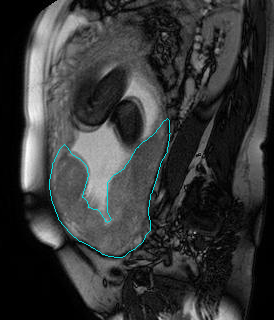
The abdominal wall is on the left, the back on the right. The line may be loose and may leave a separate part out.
Sagittal MRI of a pregnant patient, BTFE (balanced gradient echo), with an outline drawn in.
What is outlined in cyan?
The placenta accreta region of interest. It takes up about 8% of the picture's area.